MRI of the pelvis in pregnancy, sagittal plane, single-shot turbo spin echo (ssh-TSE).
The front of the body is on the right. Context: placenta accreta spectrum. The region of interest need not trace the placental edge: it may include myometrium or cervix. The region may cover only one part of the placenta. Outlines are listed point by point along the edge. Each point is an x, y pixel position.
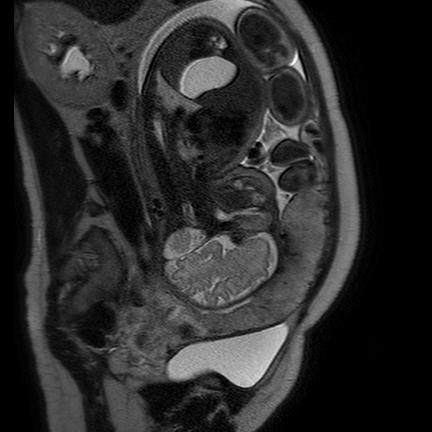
At its thickest the region of interest for placenta accreta measures about 25% of its long extent.
{"region of interest for placenta accreta": "outline 322,184 296,194 287,205 284,259 273,281 244,306 227,312 207,314 186,306 204,333 237,334 271,325 303,303 323,268 328,238 328,198"}